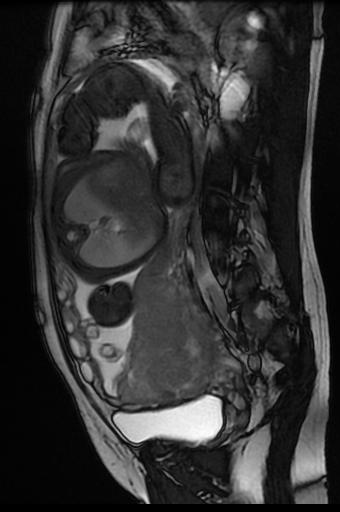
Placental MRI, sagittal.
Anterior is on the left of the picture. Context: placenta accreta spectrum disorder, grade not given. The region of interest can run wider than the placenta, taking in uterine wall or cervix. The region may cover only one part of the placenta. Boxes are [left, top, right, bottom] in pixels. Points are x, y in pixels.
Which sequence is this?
BTFE (balanced gradient echo).
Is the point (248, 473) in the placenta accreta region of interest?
No, it lies outside the region.
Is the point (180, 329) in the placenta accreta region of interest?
Yes, it is inside.
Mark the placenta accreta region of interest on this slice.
Placenta accreta region of interest: box [118, 224, 216, 411].